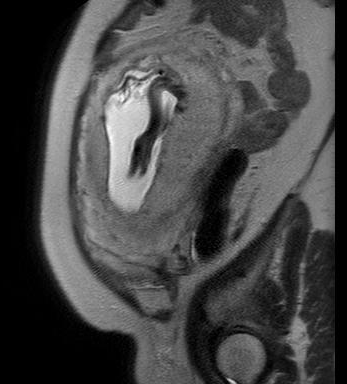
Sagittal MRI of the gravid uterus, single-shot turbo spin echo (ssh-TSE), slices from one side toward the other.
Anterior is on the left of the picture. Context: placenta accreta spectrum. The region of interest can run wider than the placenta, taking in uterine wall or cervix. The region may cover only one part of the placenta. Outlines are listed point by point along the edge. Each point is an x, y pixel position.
Image 1: placenta accreta region of interest, outline 170,45 200,53 217,72 225,91 222,130 174,254 140,263 114,254 87,235 75,193 77,124 90,97 104,129 103,195 119,213 140,213 165,138 189,106 187,85 161,57.
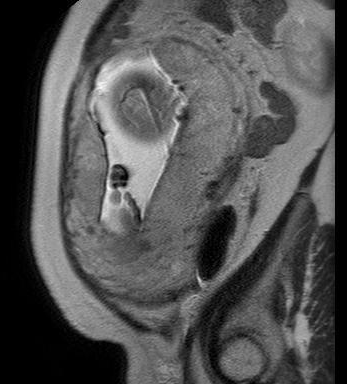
Image 2: region of interest, outline 175,38 217,58 237,79 247,108 242,143 236,172 207,225 185,287 170,297 130,297 101,290 78,265 63,231 65,182 80,128 85,116 90,117 106,149 98,218 119,239 128,240 140,231 191,102 159,64 160,41.
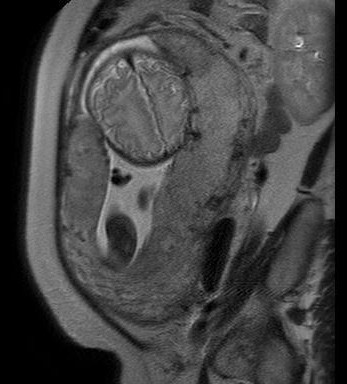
Image 3: region of interest, outline 179,29 208,41 246,80 254,122 241,172 221,217 208,231 201,272 185,310 160,324 135,319 95,300 66,264 59,193 63,143 86,120 104,142 108,168 94,234 96,254 117,272 129,270 155,230 154,202 198,128 199,104 188,71 151,30.
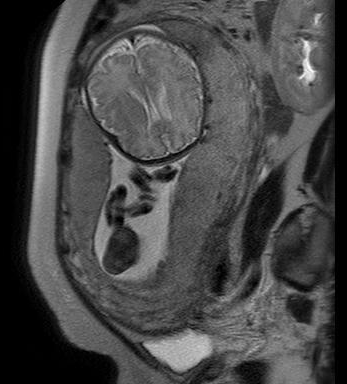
Image 4: region of interest, outline 158,16 202,24 239,52 257,88 261,128 248,190 228,227 209,293 198,316 181,327 170,327 163,281 172,252 182,169 206,135 212,108 209,74 196,48 157,24.
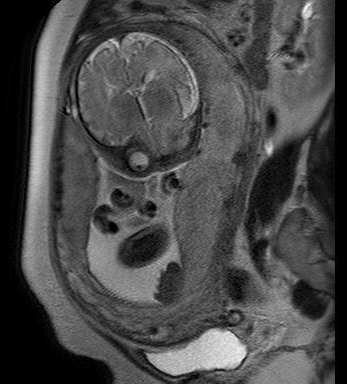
Image 5: region of interest, outline 160,19 183,22 215,40 240,66 254,99 245,194 222,272 222,319 198,334 188,324 176,216 210,107 205,76 189,50 161,30 136,24.
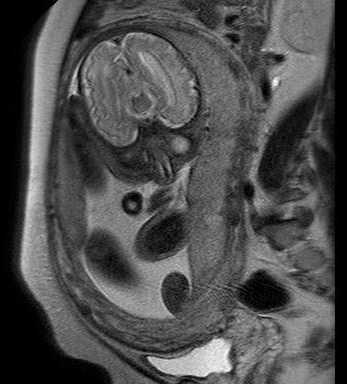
Image 6: region of interest, outline 156,17 193,26 221,40 240,61 253,88 240,183 241,271 225,329 205,338 197,337 192,314 190,243 197,211 191,183 211,131 213,98 188,50 139,22.
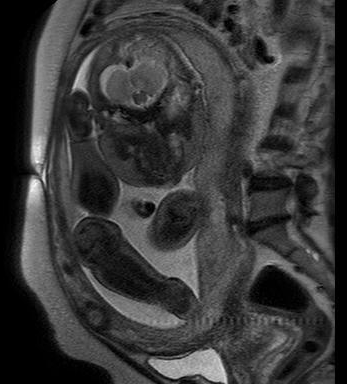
Image 7: region of interest, outline 174,16 227,46 245,67 251,88 253,126 241,168 239,208 242,227 256,253 243,291 244,307 285,325 294,335 286,357 271,370 242,369 211,341 199,252 209,208 196,184 208,140 207,83 183,49 159,29.
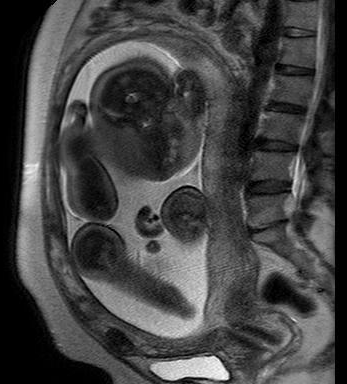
Image 8: region of interest, outline 168,23 188,30 213,49 244,89 235,166 241,224 257,256 255,296 269,310 287,312 299,336 291,352 271,360 250,363 226,355 206,321 214,218 204,187 209,101 195,73 143,36.
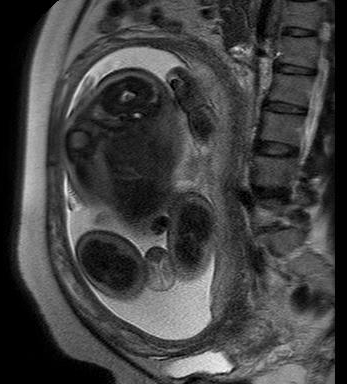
Image 9: region of interest, outline 180,33 209,47 237,83 244,100 245,133 237,186 248,232 247,302 260,318 273,325 273,338 256,354 233,358 217,348 214,336 210,291 220,226 207,185 217,118 207,90 195,77 189,63 160,44.
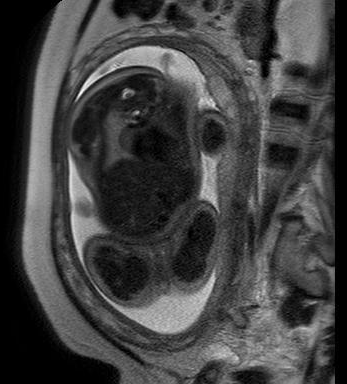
Image 10: region of interest, outline 186,32 195,33 230,65 254,95 257,110 256,162 245,200 239,266 223,306 208,319 203,313 218,277 221,161 234,136 229,119 212,97 207,76 192,56 150,37.
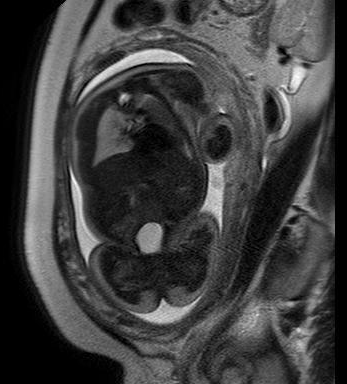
Image 11: region of interest, outline 184,38 214,49 238,71 253,96 261,131 253,204 236,264 224,294 188,317 209,290 221,249 226,165 238,151 241,126 221,107 201,67 161,45.
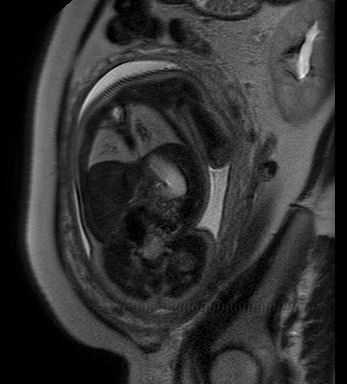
Image 12: region of interest, outline 179,49 217,59 237,78 255,111 259,135 249,204 235,240 232,259 209,299 235,157 236,135 233,113 209,86 174,57.